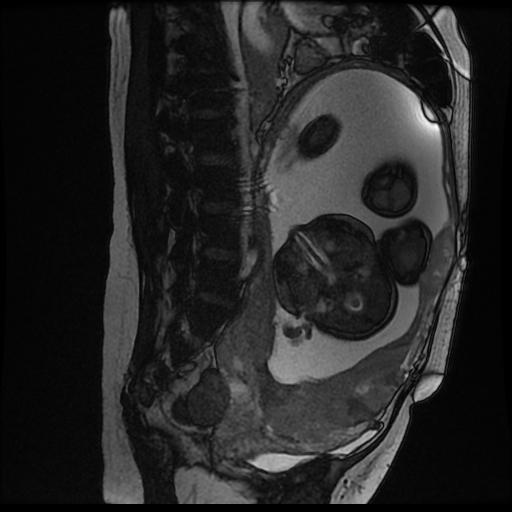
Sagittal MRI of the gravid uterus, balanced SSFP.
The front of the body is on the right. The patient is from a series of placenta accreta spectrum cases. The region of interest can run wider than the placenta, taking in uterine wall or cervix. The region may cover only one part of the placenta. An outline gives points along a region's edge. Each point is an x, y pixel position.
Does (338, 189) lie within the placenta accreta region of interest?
No.
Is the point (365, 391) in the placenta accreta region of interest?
Yes.
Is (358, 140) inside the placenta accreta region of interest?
No, it lies outside the region.
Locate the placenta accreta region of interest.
Placenta accreta region of interest: outline 264,216 257,242 258,266 241,310 215,346 218,366 231,389 229,412 216,426 216,441 226,458 244,458 263,450 326,451 352,441 377,421 422,351 451,266 453,239 447,224 423,278 414,323 403,340 331,378 282,384 267,365 271,291 269,230.